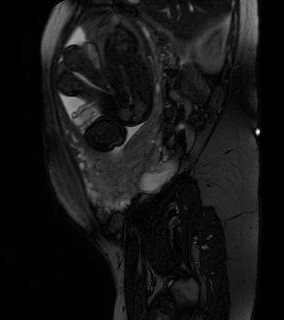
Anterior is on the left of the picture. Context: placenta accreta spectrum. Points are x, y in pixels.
Sagittal MRI of a pregnant patient, balanced steady-state free precession.
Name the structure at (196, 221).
Femoral head.
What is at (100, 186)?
Placenta.
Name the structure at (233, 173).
Gluteal muscle.
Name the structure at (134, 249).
Hip or thigh muscle.
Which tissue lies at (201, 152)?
Hip bone.